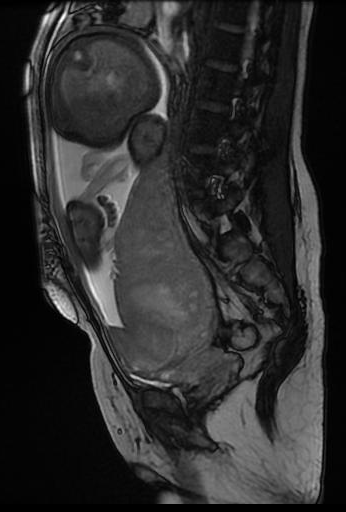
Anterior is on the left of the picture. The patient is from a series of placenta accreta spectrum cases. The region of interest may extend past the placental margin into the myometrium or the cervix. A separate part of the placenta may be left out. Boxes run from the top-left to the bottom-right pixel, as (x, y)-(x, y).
Sagittal MRI of a pregnant patient, balanced steady-state free precession.
At its thickest the placental region of interest measures about 40% of its long extent. From top to bottom the region covers roughly 45% of the picture.
Position of the placental region of interest: box (106, 147)-(222, 382).